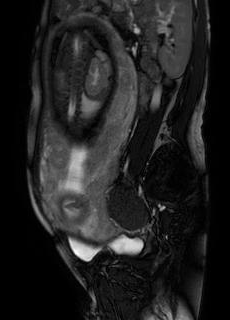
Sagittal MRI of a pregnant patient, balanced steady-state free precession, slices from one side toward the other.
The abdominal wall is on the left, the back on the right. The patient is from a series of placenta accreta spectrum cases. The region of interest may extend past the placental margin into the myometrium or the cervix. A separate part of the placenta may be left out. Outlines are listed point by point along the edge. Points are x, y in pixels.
Image 1: placental region of interest, outline 114,30 133,60 136,70 136,103 116,181 104,196 108,217 118,230 112,239 98,241 86,239 77,232 87,227 94,217 92,202 85,190 84,167 107,125 118,86 119,68 110,34.
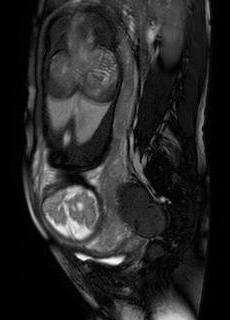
Image 2: region of interest, outline 122,37 128,40 137,69 137,94 126,148 128,168 118,184 115,200 118,219 129,228 124,242 109,252 96,254 92,249 105,226 107,210 99,184 112,157 115,112 125,75.
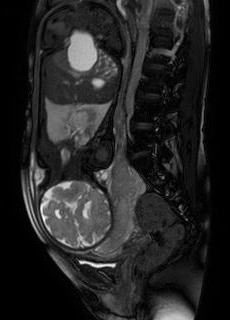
Image 3: region of interest, outline 118,105 122,105 126,120 125,154 144,187 134,202 136,227 148,233 148,236 144,247 132,254 116,258 93,258 91,251 109,237 115,226 111,172 115,161 115,112.
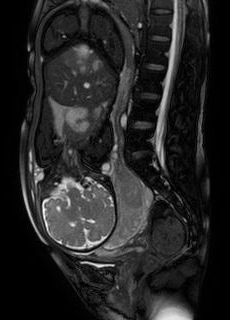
Image 4: region of interest, outline 117,16 128,31 134,46 130,90 125,111 119,120 123,143 121,163 138,177 144,188 149,188 152,197 147,226 136,239 146,246 144,250 115,259 94,259 88,257 112,237 119,217 115,179 118,158 115,113 126,58.
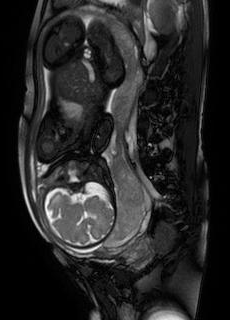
Image 5: region of interest, outline 109,13 127,23 138,39 144,76 122,137 136,176 147,194 150,214 148,228 131,245 111,258 105,258 96,255 118,220 118,195 113,175 113,154 118,140 115,100 127,74 127,58 113,33.
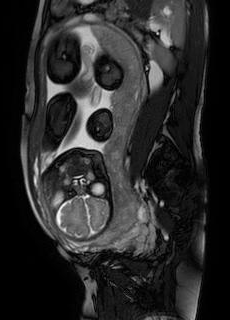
Image 6: region of interest, outline 92,21 105,21 122,29 139,46 147,86 129,135 125,164 132,188 147,205 146,222 136,238 99,248 89,248 111,226 116,211 107,150 115,127 114,97 123,87 127,70 91,30.
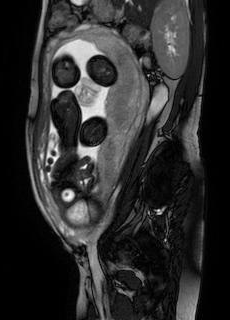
Image 7: region of interest, outline 93,23 116,30 126,41 146,79 148,93 142,125 107,201 97,164 108,131 105,105 120,72 109,54 79,38 81,30.
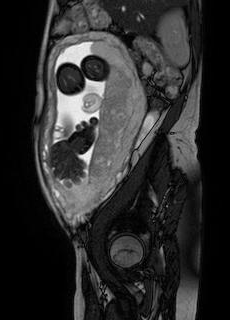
Image 8: region of interest, outline 98,31 115,35 127,50 146,103 129,161 119,181 100,197 90,183 90,169 112,66 92,51 96,44 94,33.